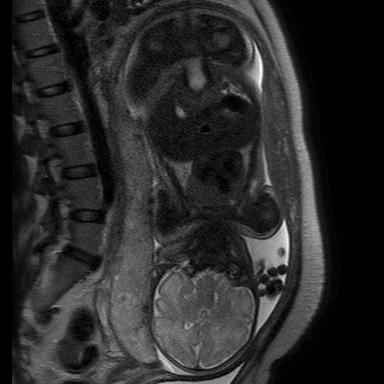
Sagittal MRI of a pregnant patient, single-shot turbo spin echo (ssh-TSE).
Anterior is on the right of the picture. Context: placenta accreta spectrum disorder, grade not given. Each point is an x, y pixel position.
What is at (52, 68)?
Maternal vertebral body.
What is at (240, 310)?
Fetal brain.
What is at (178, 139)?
Fetal trunk.
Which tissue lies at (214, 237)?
Fetal face or neck.